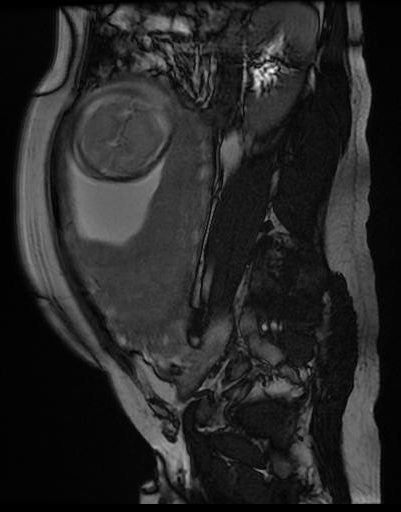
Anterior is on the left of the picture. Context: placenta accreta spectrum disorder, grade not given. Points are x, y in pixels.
Placental MRI, sagittal, balanced SSFP.
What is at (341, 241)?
Subcutaneous fat.
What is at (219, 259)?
Iliopsoas muscle.
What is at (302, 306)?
Hip bone.
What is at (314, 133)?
Paraspinal muscle.
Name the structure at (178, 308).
Placenta.